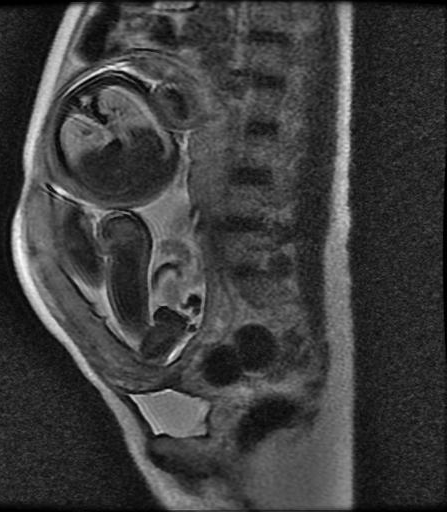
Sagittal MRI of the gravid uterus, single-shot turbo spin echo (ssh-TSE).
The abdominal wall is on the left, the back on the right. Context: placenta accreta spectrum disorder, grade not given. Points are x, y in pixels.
Maternal bowel: (202, 35).
Myometrium: (213, 272).
Subcutaneous fat: (339, 393) and (324, 474).